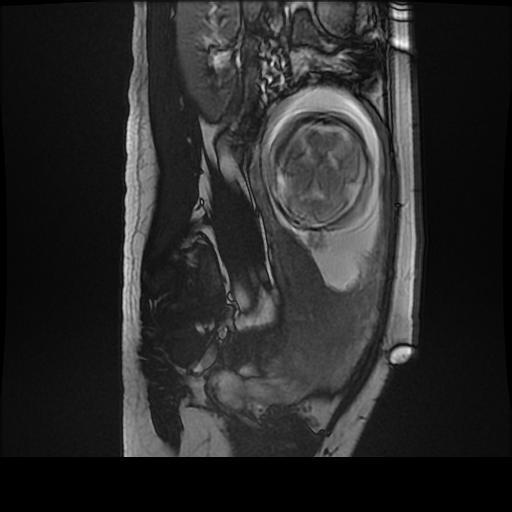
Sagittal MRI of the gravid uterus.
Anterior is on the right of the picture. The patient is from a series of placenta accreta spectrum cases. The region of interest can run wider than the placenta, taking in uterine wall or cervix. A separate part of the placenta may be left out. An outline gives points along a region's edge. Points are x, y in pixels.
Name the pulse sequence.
BTFE (balanced gradient echo).
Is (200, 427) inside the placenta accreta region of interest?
No, it is outside.
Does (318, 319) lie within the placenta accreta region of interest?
Yes, it is inside.
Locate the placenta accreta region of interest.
Placenta accreta region of interest: outline 263,218 280,322 275,350 262,366 319,390 339,388 353,375 389,289 386,234 356,281 334,290 291,237.